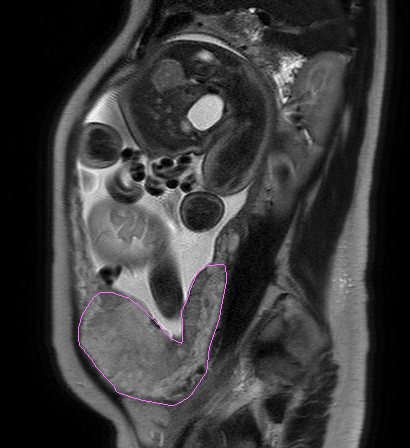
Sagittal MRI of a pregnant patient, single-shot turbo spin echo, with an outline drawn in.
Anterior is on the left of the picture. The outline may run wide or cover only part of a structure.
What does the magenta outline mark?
The placenta accreta region of interest. It takes up about 6% of the picture's area. From top to bottom the region covers roughly 30% of the picture.